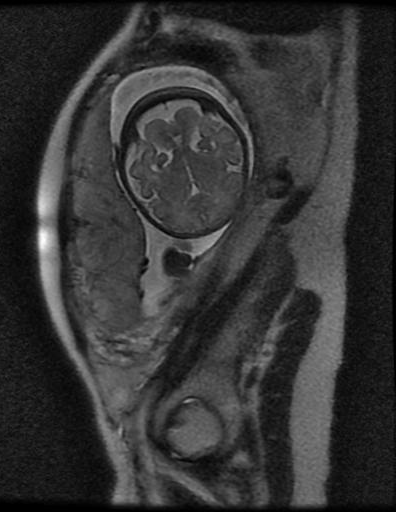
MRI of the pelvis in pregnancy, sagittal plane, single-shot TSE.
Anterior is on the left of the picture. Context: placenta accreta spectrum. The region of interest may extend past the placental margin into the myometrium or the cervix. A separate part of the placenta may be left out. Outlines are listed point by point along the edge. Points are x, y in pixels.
- From top to bottom the region of interest for placenta accreta covers roughly 55% of the picture.
Position of the region of interest for placenta accreta: outline 111,86 105,120 109,159 116,184 141,229 139,311 147,319 156,318 151,350 129,364 105,354 85,336 71,305 68,266 68,208 78,127 91,100.